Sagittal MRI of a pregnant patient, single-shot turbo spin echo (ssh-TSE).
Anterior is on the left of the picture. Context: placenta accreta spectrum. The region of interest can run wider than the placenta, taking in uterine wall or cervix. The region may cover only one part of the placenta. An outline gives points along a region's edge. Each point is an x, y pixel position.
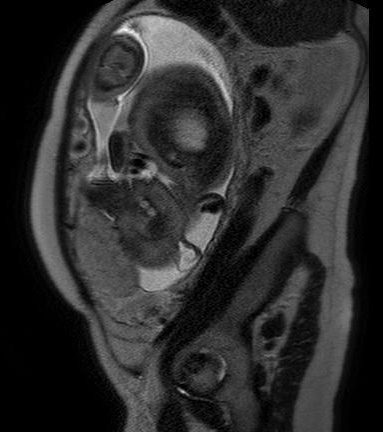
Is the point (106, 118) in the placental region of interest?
No.
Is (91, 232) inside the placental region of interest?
Yes.
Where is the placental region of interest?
Placental region of interest: outline 70,196 81,196 112,223 136,265 135,297 123,309 108,313 79,270 69,231.